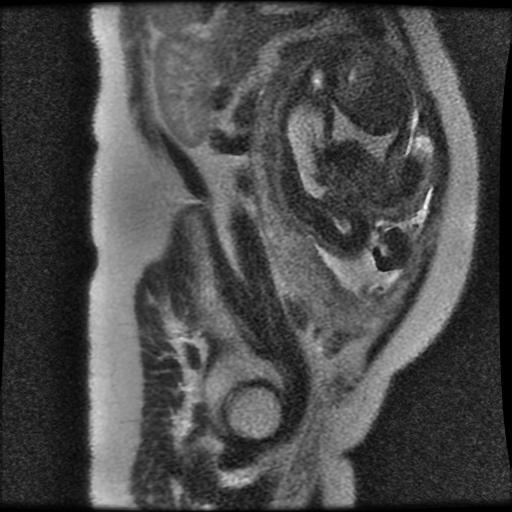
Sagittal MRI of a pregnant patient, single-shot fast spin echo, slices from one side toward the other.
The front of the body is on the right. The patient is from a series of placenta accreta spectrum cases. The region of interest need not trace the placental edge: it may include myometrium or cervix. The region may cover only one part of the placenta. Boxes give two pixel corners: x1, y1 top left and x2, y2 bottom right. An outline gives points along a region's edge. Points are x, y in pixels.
Image 1: placental region of interest, outline 257,191 262,225 278,261 321,328 351,328 372,320 381,306 348,290 309,236 268,196.
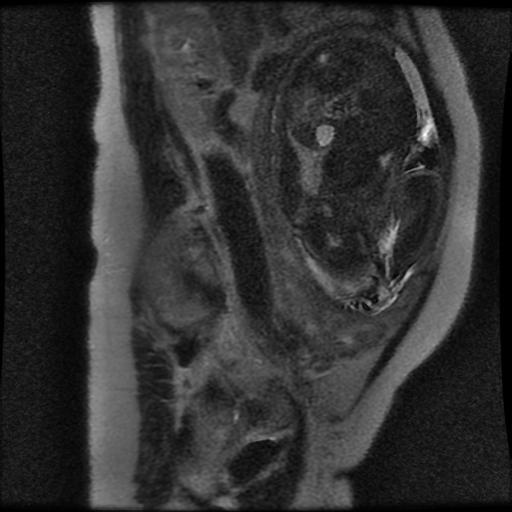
Image 2: region of interest, outline 264,207 277,273 280,320 300,344 337,359 370,346 405,319 426,270 406,282 391,312 386,307 368,316 358,315 320,290 304,266 294,233 276,210.
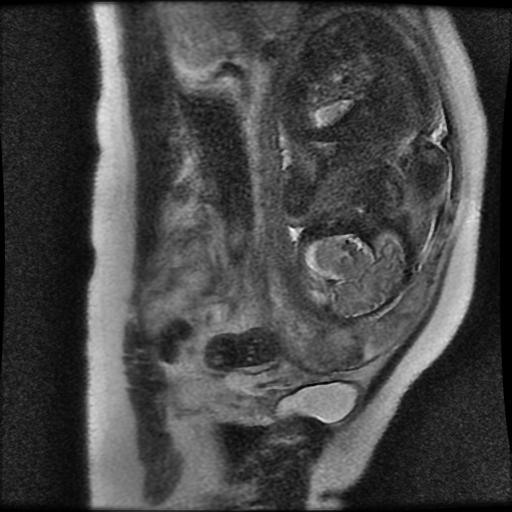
Image 3: region of interest, outline 275,220 268,220 270,331 279,349 302,370 333,373 352,368 383,353 413,330 445,234 397,303 358,323 336,323 313,314 298,294 290,240.
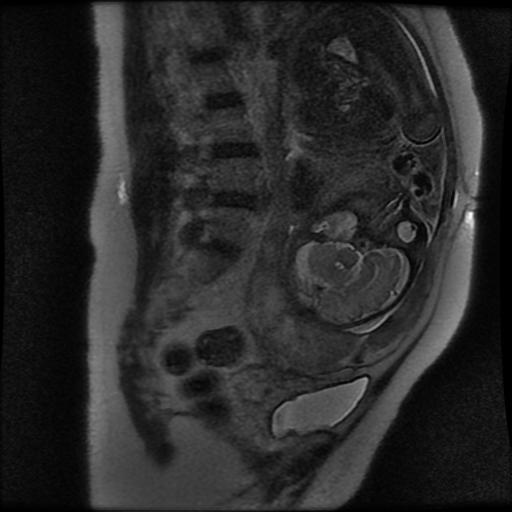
Image 4: region of interest, outline 286,201 270,214 249,282 246,310 270,360 283,373 317,374 386,355 413,326 433,281 440,234 430,245 402,306 370,329 341,333 311,324 281,287 279,259 290,233.
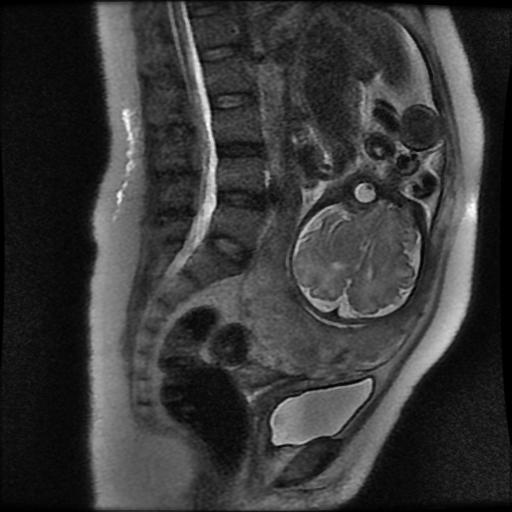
Image 5: region of interest, outline 287,194 281,198 243,284 241,320 249,363 237,370 236,379 250,406 270,403 310,381 356,376 379,364 402,344 422,311 437,262 439,241 431,249 413,298 396,314 357,327 330,328 308,314 289,281 285,252 297,195.
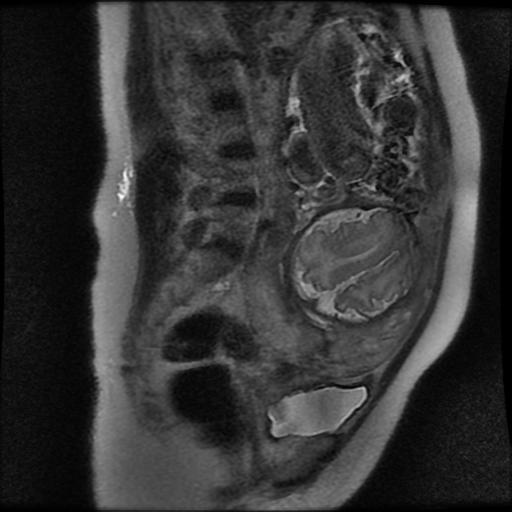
Image 6: region of interest, outline 273,172 243,266 246,303 266,361 231,361 242,392 264,407 379,364 404,337 428,291 442,210 435,195 423,208 425,255 406,297 364,328 329,332 283,294 278,273 294,216.
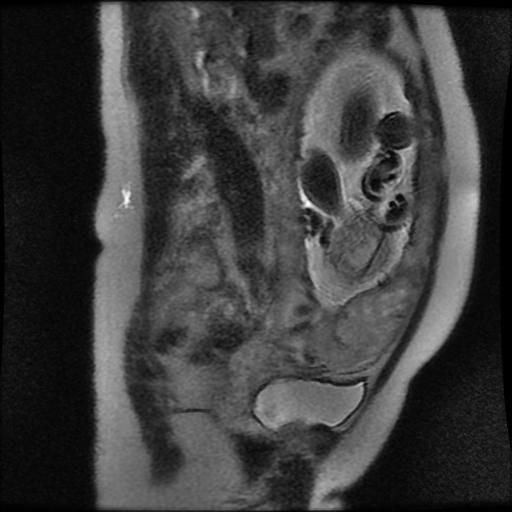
Image 7: region of interest, outline 294,116 266,146 269,275 257,353 269,371 286,379 356,372 384,353 430,268 432,155 423,143 412,231 390,277 356,305 328,313 303,253.
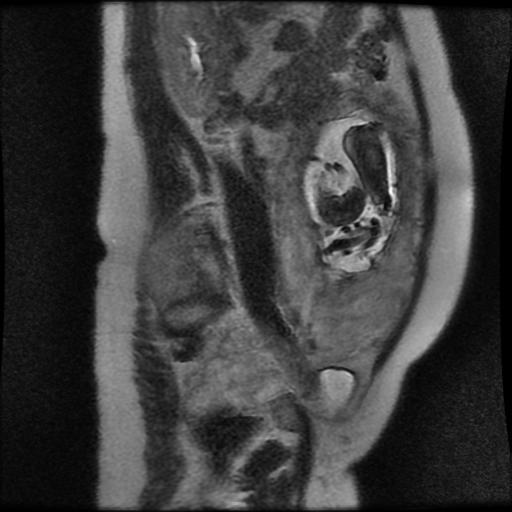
Image 8: region of interest, outline 315,124 278,160 269,190 281,267 280,305 297,342 315,362 339,362 379,342 406,307 421,264 423,184 414,157 389,128 400,178 400,217 394,234 376,261 352,275 324,266 316,254 301,188.
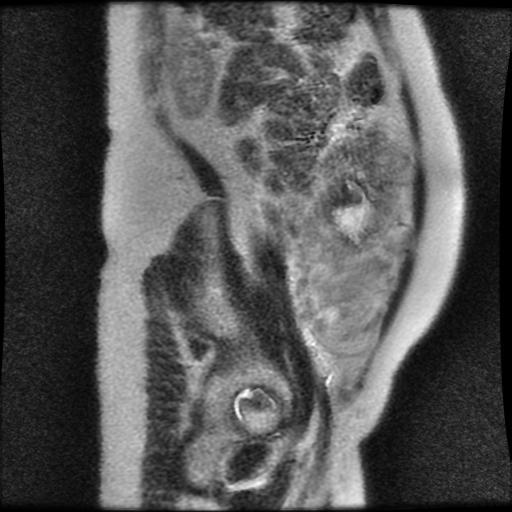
Image 9: region of interest, box x1=291 y1=137 x2=415 y2=334.